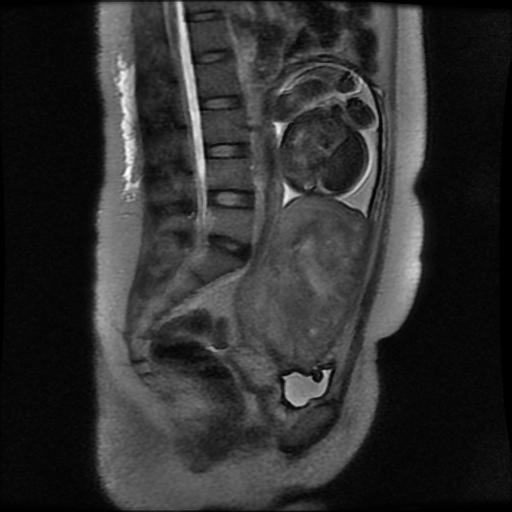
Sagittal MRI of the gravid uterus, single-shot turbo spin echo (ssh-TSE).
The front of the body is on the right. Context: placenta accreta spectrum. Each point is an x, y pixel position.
Position of the maternal vertebral body: (220, 78).
Position of the subcutaneous fat: (125, 235) and (147, 464).
Position of the placenta: (298, 310).